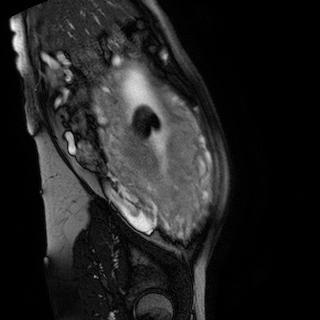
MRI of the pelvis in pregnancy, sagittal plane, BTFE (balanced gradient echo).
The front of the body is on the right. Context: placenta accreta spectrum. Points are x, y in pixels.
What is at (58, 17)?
Maternal liver.
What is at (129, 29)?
Maternal bowel.
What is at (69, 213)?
Subcutaneous fat.
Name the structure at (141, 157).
Placenta.